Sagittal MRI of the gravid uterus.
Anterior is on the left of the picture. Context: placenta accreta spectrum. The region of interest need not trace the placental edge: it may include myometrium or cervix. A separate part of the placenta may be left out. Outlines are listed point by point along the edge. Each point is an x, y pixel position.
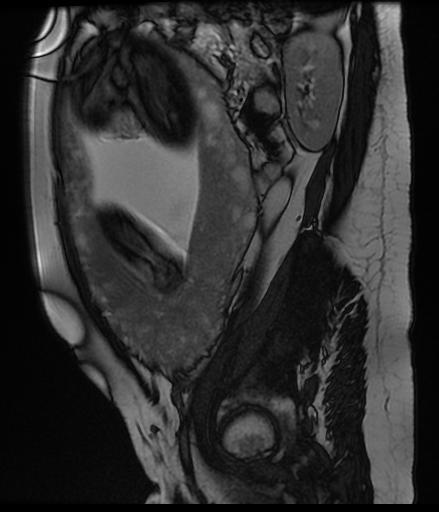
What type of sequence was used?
Balanced SSFP.
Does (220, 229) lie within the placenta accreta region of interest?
Yes.
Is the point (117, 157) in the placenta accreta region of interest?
No, it is outside.
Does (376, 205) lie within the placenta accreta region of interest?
No, it lies outside the region.
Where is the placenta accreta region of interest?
Placenta accreta region of interest: outline 183,53 213,77 234,131 247,145 256,226 233,273 224,328 208,353 172,380 138,360 90,296 60,201 60,120 90,169 91,206 108,254 142,288 162,301 170,297 191,278 189,240 199,189 201,107 181,64.